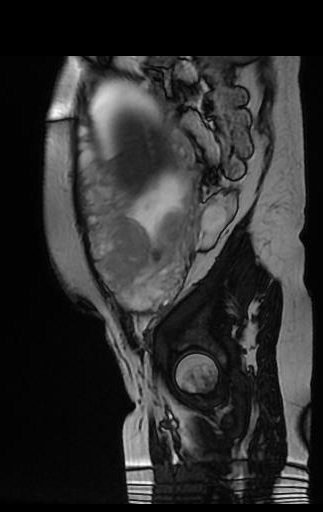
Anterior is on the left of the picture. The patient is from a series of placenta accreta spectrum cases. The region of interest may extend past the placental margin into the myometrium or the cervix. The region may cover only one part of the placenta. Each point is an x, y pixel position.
Placental MRI, sagittal, balanced SSFP.
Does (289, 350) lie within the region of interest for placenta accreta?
No, it lies outside the region.
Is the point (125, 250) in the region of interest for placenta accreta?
Yes, it is inside.
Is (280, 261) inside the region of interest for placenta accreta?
No.